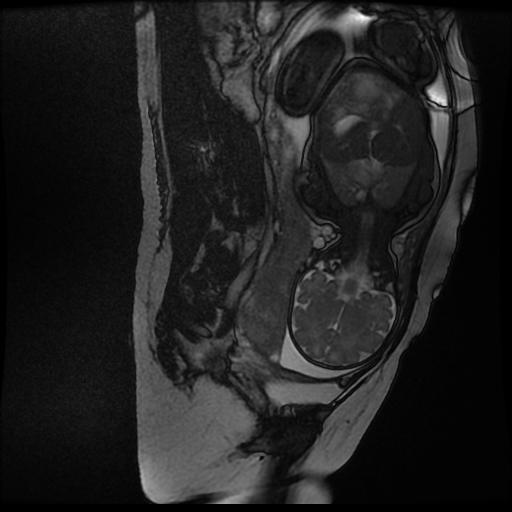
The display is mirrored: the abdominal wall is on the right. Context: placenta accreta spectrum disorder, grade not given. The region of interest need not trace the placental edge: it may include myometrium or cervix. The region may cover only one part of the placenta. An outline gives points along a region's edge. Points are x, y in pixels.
Placental MRI, sagittal, balanced turbo field echo.
{"region of interest for placenta accreta": "outline 277,131 264,136 276,189 275,241 239,301 236,346 228,351 230,373 280,377 279,350 289,280 310,245 306,217 288,186 293,151 288,136"}
The region spans about 50% of the picture's height. It fills about 3% of the picture.